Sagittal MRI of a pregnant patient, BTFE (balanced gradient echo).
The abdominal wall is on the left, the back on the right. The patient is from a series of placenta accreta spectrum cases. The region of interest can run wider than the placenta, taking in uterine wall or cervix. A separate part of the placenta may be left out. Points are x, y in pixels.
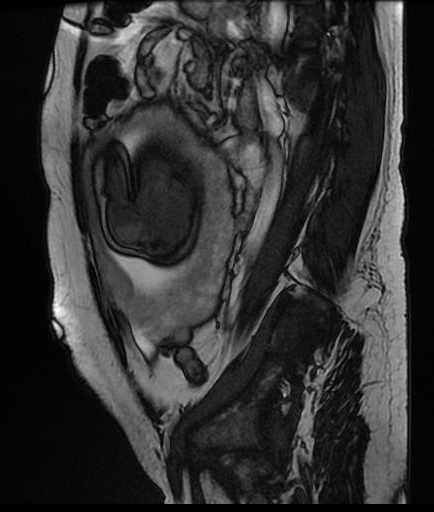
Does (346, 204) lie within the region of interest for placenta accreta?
No, it is outside.
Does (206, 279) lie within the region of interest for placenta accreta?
Yes.
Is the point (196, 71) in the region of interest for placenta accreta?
No, it lies outside the region.